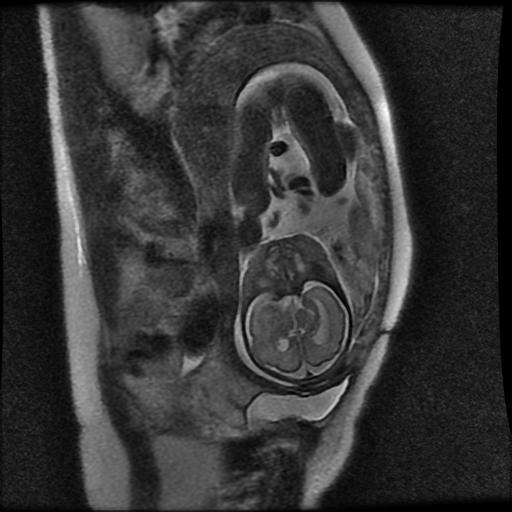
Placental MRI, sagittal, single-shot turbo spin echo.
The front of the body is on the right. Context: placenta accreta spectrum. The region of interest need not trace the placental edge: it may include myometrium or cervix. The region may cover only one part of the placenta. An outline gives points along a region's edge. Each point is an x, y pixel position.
Measurements: The placental region of interest is at most about 35% as thick as it is long.
Position of the placental region of interest: outline 370,184 362,188 352,220 333,247 354,301 360,334 374,309 387,247 386,210.